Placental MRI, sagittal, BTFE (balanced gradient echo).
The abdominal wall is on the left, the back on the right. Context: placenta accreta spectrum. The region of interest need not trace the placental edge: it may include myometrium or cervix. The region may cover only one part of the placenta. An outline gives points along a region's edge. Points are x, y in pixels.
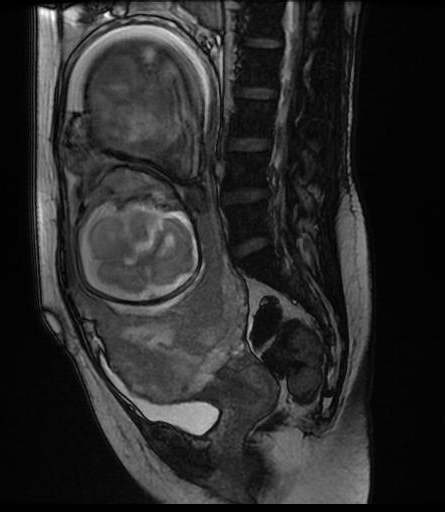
From top to bottom the region of interest for placenta accreta covers roughly 40% of the picture.
Region of interest for placenta accreta: outline 217,205 230,261 244,283 247,344 280,391 249,413 132,396 110,370 96,322 80,313 72,290 70,260 84,295 102,303 112,318 155,317 178,304 204,274 201,215.